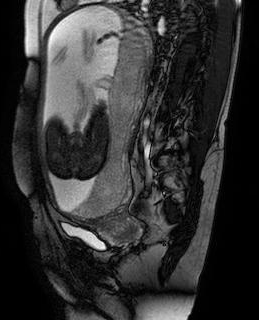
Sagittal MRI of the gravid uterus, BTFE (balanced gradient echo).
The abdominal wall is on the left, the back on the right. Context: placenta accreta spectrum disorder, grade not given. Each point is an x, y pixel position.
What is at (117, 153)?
Placenta.
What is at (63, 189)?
Amniotic fluid.
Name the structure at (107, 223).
Cervix.